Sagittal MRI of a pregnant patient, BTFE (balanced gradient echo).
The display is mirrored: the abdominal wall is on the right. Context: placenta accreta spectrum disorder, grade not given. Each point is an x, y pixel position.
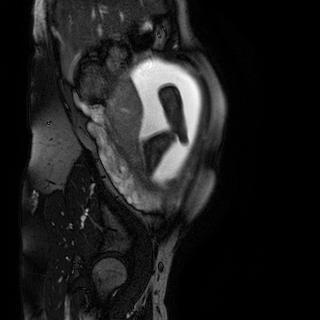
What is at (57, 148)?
Gluteal muscle.
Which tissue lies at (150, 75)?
Amniotic fluid.
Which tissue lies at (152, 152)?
Fetal limb.
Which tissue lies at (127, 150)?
Placenta.
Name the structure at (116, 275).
Femoral head.